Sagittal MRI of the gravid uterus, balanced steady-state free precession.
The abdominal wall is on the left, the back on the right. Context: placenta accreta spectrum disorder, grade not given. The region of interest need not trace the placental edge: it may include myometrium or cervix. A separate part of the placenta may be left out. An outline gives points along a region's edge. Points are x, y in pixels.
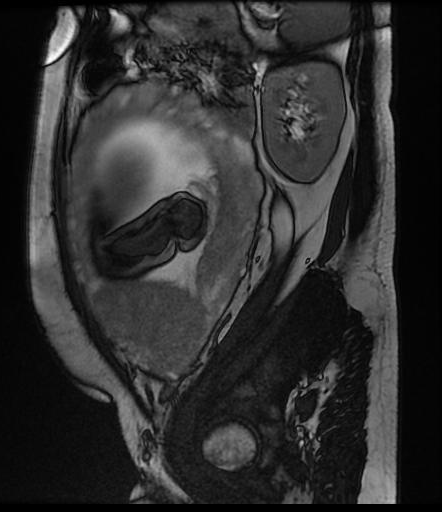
The placental region of interest is at most about 35% as thick as it is long.
Position of the placental region of interest: outline 204,131 243,140 261,171 262,206 237,287 211,327 201,359 180,375 152,373 126,355 94,296 102,282 155,280 194,296 218,202 217,161.